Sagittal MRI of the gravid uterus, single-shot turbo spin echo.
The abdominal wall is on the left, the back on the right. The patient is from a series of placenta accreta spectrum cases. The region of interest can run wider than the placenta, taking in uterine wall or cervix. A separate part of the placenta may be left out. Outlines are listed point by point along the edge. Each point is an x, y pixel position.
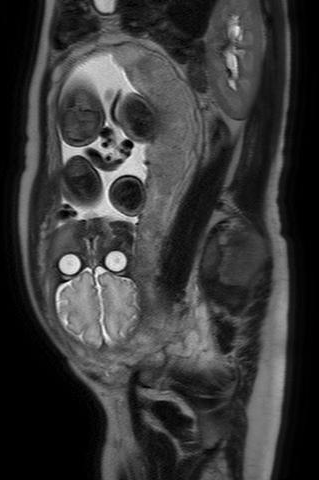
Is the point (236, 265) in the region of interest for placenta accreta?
No, it is outside.
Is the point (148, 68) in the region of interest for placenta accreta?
Yes, it lies within the region.
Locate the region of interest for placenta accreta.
Region of interest for placenta accreta: outline 125,34 153,43 178,67 193,92 204,128 199,164 177,204 163,249 171,321 161,350 135,356 131,353 145,320 145,296 136,263 150,195 152,148 161,133 159,115 152,103 115,55 115,41.